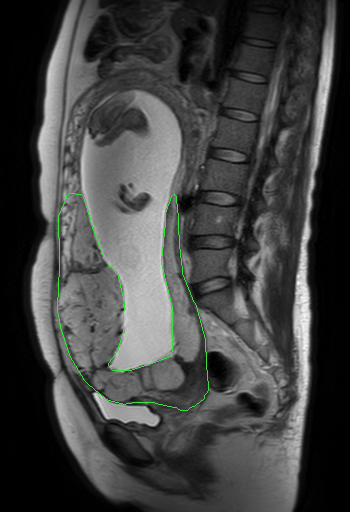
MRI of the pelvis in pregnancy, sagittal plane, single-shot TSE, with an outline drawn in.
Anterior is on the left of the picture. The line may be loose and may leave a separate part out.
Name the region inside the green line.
The placental region of interest. It spans about 40% of the picture's height. It fills about 8% of the picture.